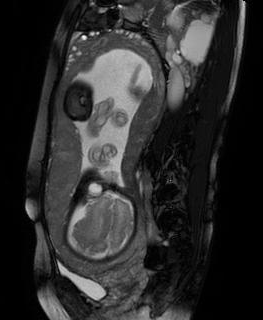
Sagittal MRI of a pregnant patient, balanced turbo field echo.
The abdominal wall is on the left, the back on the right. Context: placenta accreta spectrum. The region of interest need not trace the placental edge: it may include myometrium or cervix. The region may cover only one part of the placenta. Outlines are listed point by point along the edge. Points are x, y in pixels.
- The region of interest for placenta accreta fills about 10% of the picture.
Region of interest for placenta accreta: outline (73, 45) (89, 53) (92, 61) (86, 68) (74, 69) (62, 99) (64, 113) (78, 132) (80, 148) (78, 176) (69, 192) (62, 237) (66, 250) (82, 261) (114, 260) (130, 244) (138, 225) (138, 211) (133, 190) (124, 177) (122, 159) (151, 85) (163, 92) (160, 114) (133, 169) (145, 229) (144, 280) (130, 295) (113, 295) (99, 281) (71, 271) (55, 253) (44, 214) (56, 92).